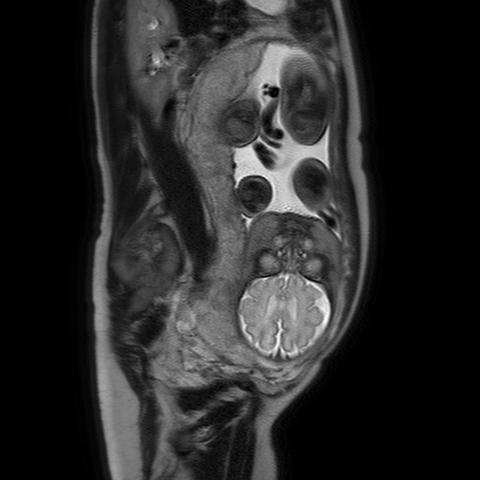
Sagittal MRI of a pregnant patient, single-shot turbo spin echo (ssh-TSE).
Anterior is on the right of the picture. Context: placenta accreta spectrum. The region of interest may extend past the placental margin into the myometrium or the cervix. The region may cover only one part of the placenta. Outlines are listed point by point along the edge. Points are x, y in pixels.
{"placental region of interest": "outline (256, 28) (215, 51) (191, 76) (179, 114) (183, 148) (222, 242) (213, 273) (186, 305) (179, 330) (187, 367) (211, 377) (281, 381) (300, 369) (253, 361) (236, 339) (236, 258) (244, 233) (231, 208) (230, 168) (217, 134) (219, 108) (258, 59)"}
From top to bottom the region covers roughly 75% of the picture.